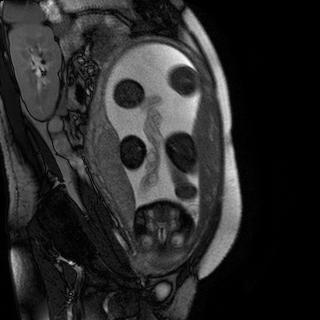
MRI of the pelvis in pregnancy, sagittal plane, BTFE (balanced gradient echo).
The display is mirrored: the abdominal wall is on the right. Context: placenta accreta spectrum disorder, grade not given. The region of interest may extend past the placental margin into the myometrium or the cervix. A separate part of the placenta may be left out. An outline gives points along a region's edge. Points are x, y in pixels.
The region of interest for placenta accreta spans about 45% of the picture's height. It is at most about 20% as thick as it is long.
Region of interest for placenta accreta: outline (99, 100) (88, 110) (86, 159) (98, 191) (131, 247) (134, 199) (119, 160) (116, 134).